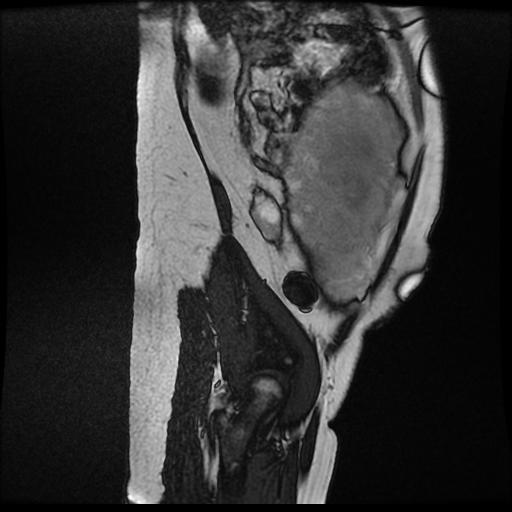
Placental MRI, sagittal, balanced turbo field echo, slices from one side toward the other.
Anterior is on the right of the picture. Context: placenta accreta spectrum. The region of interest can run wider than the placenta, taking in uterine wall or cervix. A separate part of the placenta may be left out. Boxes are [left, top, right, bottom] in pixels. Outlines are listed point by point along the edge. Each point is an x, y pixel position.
Image 1: placental region of interest, box [285, 73, 408, 305].
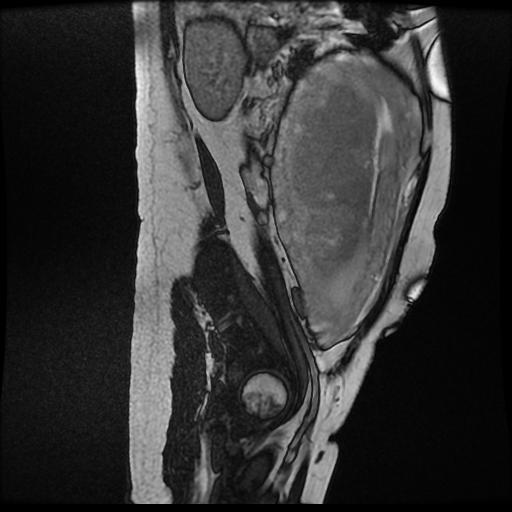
Image 2: region of interest, box [271, 49, 428, 348].
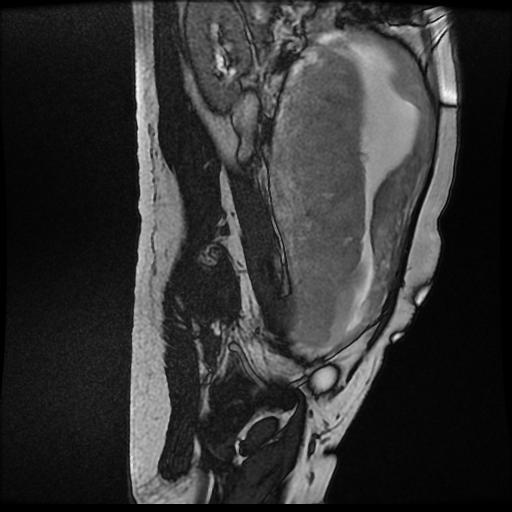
Image 3: region of interest, outline 383,36 401,92 421,111 421,133 375,197 375,276 365,315 349,330 349,285 362,223 356,76 346,61 315,44 291,68 277,104 270,190 287,263 287,340 314,361 334,354 375,319 432,153 434,106 422,76 399,44.
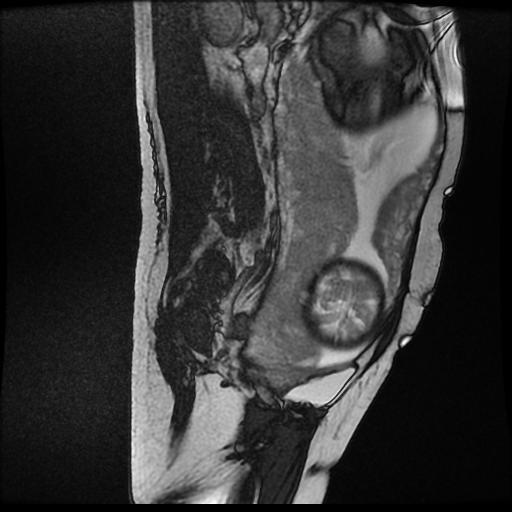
Image 4: region of interest, outline 293,56 282,62 274,107 282,237 241,356 246,374 268,389 310,375 319,350 302,326 302,290 318,266 345,247 357,218 336,130 316,83.
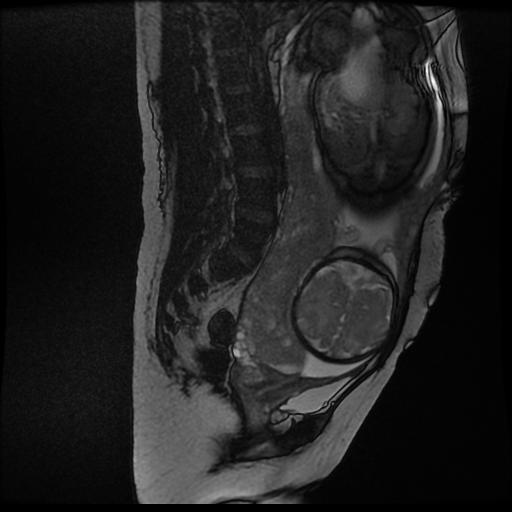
Image 5: region of interest, outline 280,62 279,118 286,191 269,249 244,290 230,374 240,398 260,409 274,409 301,389 321,385 328,378 300,375 300,348 288,333 286,319 303,271 328,249 339,204 324,177 301,100.
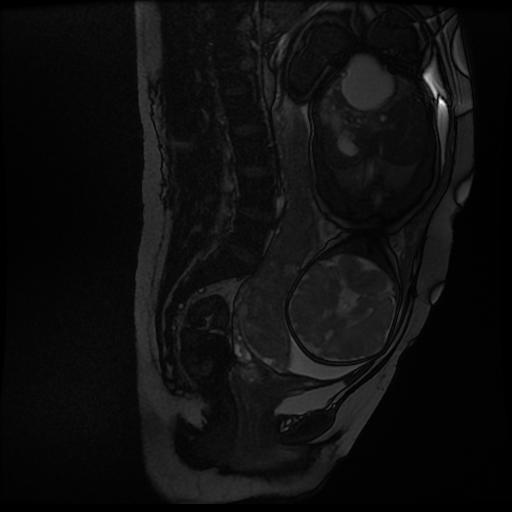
Image 6: region of interest, outline 283,95 272,128 286,200 268,250 234,303 236,357 228,371 234,394 293,395 322,384 286,372 288,340 282,300 293,276 317,248 319,227 311,206 305,122 301,111.
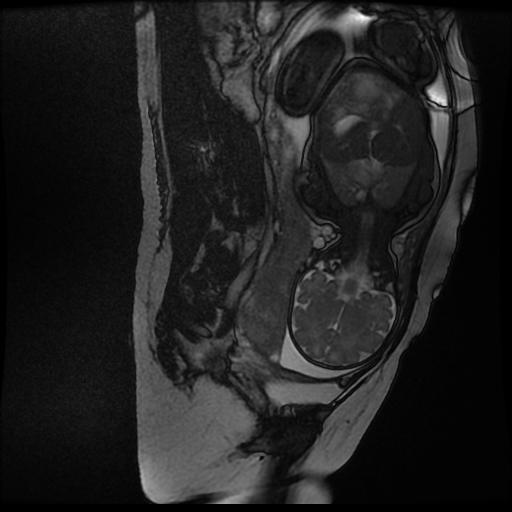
Image 7: region of interest, outline 277,131 264,136 276,189 275,241 239,301 236,346 228,351 230,373 280,377 279,350 289,280 310,245 306,217 288,186 293,151 288,136.
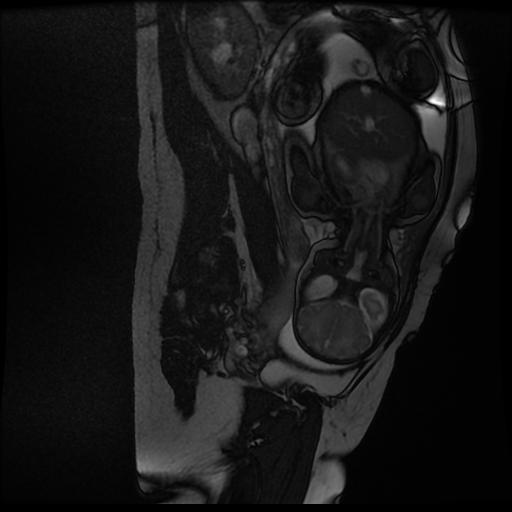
Image 8: region of interest, outline 271,132 264,134 260,139 286,264 274,291 262,304 258,314 265,342 269,348 277,351 277,335 290,312 293,278 308,247 308,239 297,217 286,203 282,186 280,146.